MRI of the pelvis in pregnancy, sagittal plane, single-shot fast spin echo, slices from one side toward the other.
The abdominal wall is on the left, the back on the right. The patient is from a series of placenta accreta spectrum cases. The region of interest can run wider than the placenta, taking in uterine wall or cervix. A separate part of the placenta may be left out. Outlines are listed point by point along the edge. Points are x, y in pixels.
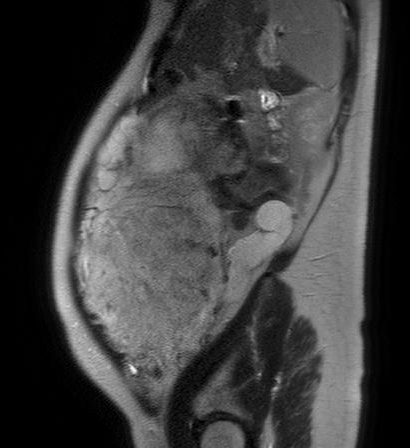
Image 1: placental region of interest, outline 125,201 189,208 203,214 218,236 224,293 214,328 172,363 144,364 117,351 92,321 77,276 80,231 100,208.
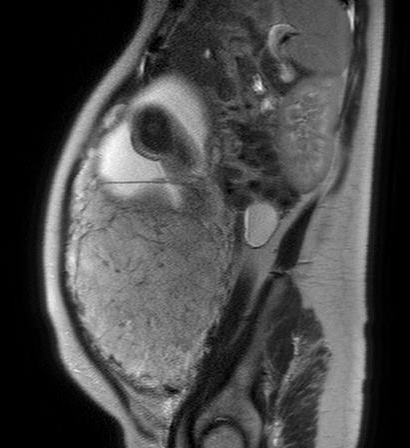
Image 2: region of interest, outline 113,204 189,215 229,244 223,307 200,370 181,395 145,393 122,378 97,356 74,310 66,260 76,230.
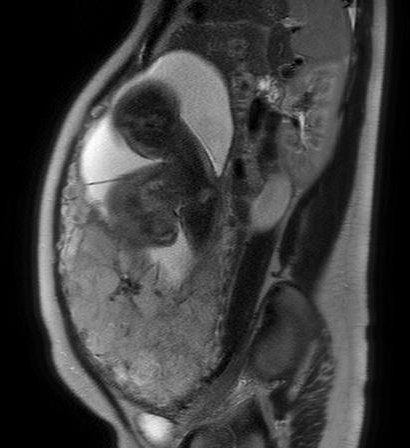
Image 3: region of interest, outline 86,214 95,214 144,255 170,288 188,283 204,254 236,230 217,370 182,412 145,409 89,359 60,291 62,258.
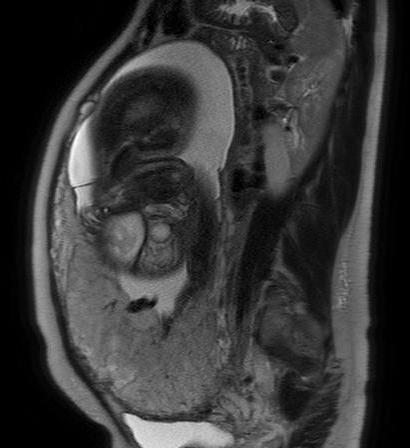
Image 4: region of interest, outline 76,231 124,293 124,303 139,312 153,311 166,336 222,258 234,356 226,387 205,413 145,417 100,385 80,354 63,304 60,279.
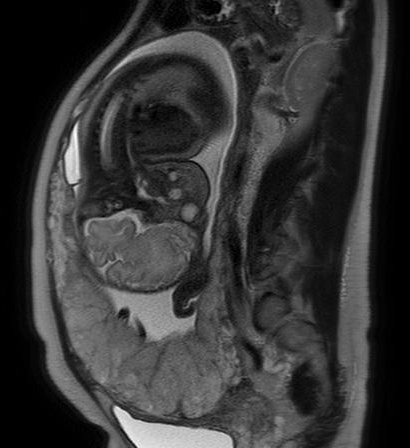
Image 5: region of interest, outline 66,218 80,269 106,298 108,313 153,344 172,336 188,341 199,328 200,304 220,239 240,373 234,396 198,418 175,421 125,405 87,372 70,339 52,271 54,237.
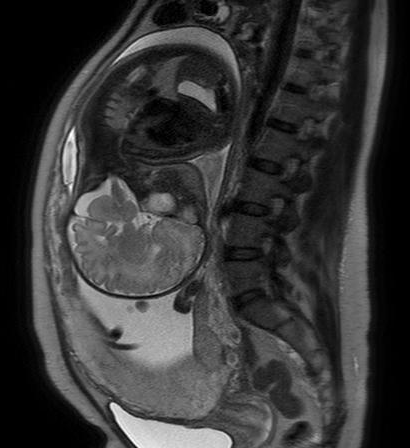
Image 6: region of interest, outline 57,187 66,198 64,259 74,293 112,355 139,373 159,375 193,359 195,305 212,259 220,256 240,329 245,387 271,406 273,430 262,444 207,425 142,415 84,375 69,349 49,279 43,223.
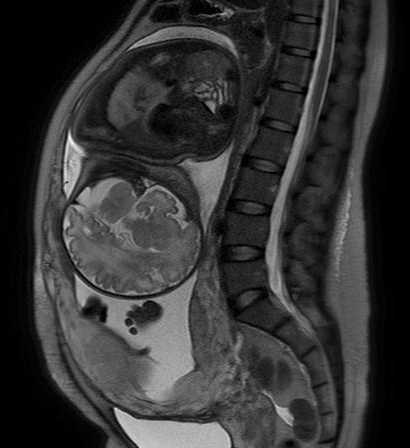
Image 7: region of interest, outline 53,188 63,199 58,216 59,238 72,276 77,313 114,336 127,350 134,361 139,392 153,405 170,405 178,382 194,371 188,313 200,268 207,260 216,268 226,315 239,341 247,374 241,399 224,415 192,421 133,413 115,405 84,379 70,350 44,270 45,224.
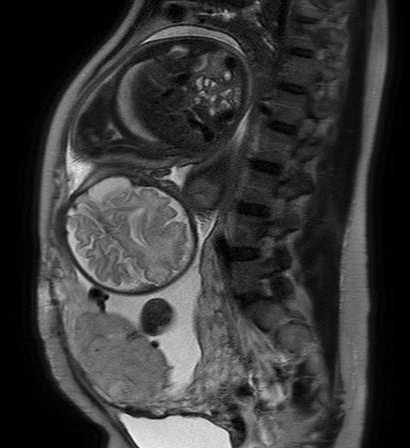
Image 8: region of interest, outline 74,307 121,316 161,351 165,387 153,401 118,405 98,390 67,341 63,314.
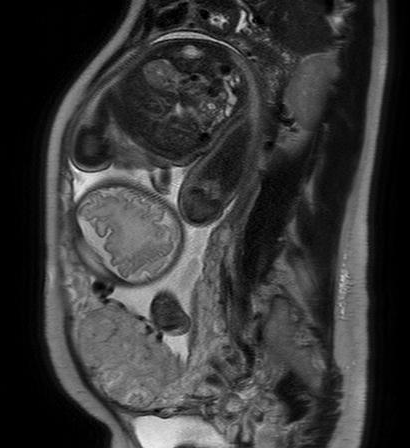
Image 9: region of interest, outline 112,303 146,324 182,366 180,381 152,407 112,402 92,386 76,358 73,307.
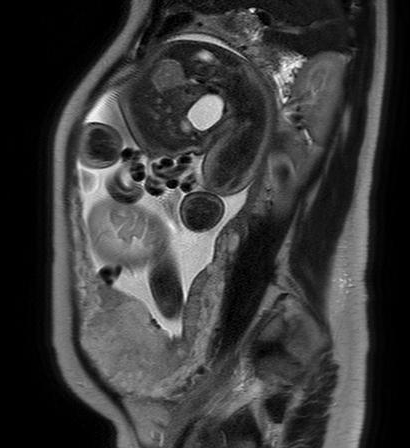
Image 10: region of interest, outline 215,266 224,272 218,314 204,372 190,393 168,403 117,390 81,345 80,326 94,298 113,294 128,299 182,345 183,310 193,285 199,272.
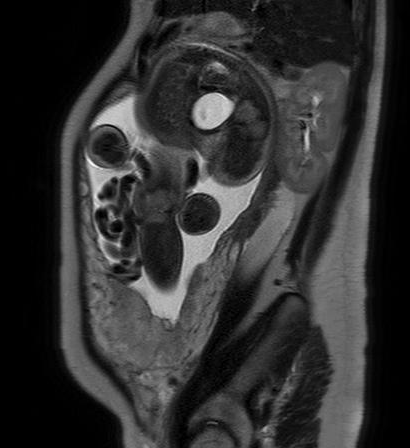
Image 11: region of interest, outline 225,259 236,261 194,366 171,380 132,378 109,358 89,305 105,281 137,292 149,312 176,334 197,265.